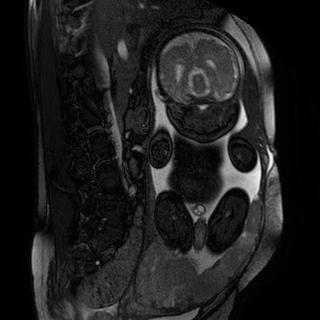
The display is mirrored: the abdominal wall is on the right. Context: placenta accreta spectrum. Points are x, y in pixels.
Placental MRI, sagittal, balanced SSFP.
Position of the fetal brain: (180, 92).
Position of the fetal limb: (238, 196) and (175, 198).
Position of the gluteal muscle: (61, 281).
Position of the rectum or sigmoid colon: (109, 282).
Position of the placenta: (199, 287).